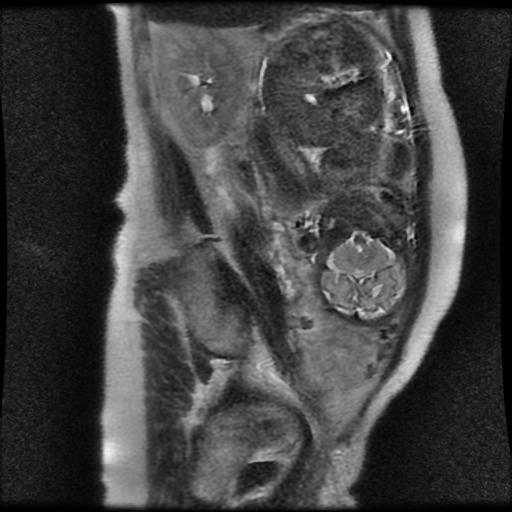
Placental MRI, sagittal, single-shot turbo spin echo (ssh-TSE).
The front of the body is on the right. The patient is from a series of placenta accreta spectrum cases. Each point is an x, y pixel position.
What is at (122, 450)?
Subcutaneous fat.
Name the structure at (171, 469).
Gluteal muscle.
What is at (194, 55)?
Maternal kidney.
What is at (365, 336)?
Placenta.
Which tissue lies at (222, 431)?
Femoral head.